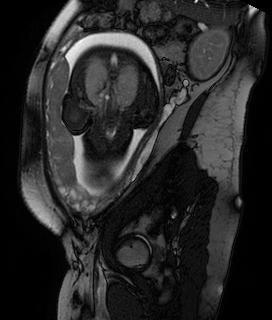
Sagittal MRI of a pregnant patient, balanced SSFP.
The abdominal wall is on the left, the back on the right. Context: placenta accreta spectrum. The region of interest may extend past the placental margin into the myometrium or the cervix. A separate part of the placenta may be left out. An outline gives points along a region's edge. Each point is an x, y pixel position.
Position of the placenta accreta region of interest: outline (58, 49) (63, 51) (67, 79) (57, 101) (57, 118) (71, 138) (72, 170) (80, 188) (94, 196) (106, 197) (101, 206) (90, 213) (75, 210) (59, 194) (47, 165) (44, 97) (51, 57).
- The region spans about 50% of the picture's height.
- It fills about 4% of the picture.